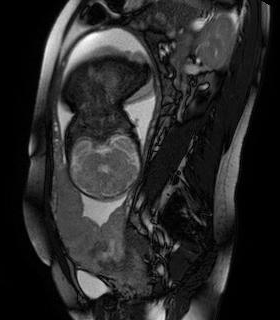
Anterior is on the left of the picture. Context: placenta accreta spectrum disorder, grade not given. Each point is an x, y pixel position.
Sagittal MRI of the gravid uterus, balanced steady-state free precession.
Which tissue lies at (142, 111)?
Amniotic fluid.
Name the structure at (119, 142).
Fetal brain.
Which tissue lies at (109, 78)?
Fetal trunk.
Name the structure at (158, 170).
Iliopsoas muscle.
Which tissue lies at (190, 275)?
Gluteal muscle.